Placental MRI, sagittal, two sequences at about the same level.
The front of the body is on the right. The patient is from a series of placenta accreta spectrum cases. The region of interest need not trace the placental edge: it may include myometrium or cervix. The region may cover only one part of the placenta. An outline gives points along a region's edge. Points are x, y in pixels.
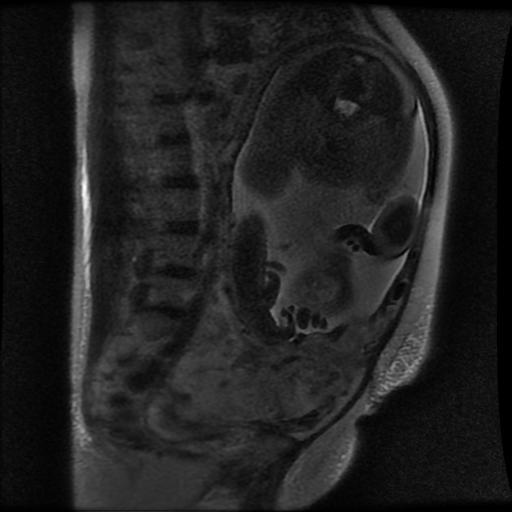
Image 1, single-shot TSE: placenta accreta region of interest, outline 216,263 190,331 146,412 160,433 178,438 258,425 294,432 314,424 336,406 369,357 388,303 369,322 266,345 239,323.
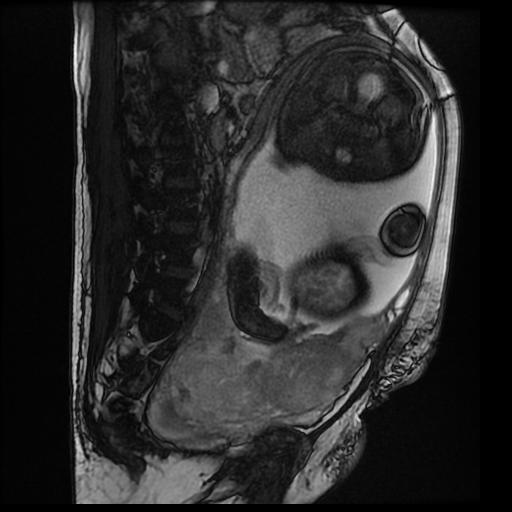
Image 2, balanced turbo field echo: region of interest, outline 225,229 212,291 150,400 152,428 173,443 235,442 271,421 309,424 341,395 388,322 380,314 359,318 274,352 240,342 226,305.